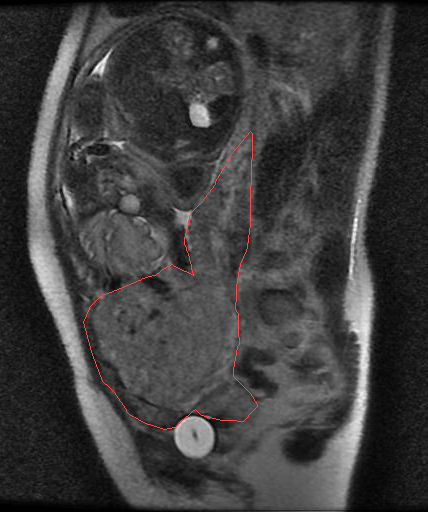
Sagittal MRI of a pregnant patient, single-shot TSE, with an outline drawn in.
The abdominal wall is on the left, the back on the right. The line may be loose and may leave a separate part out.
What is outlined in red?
The region of interest for placenta accreta. It spans about 55% of the picture's height.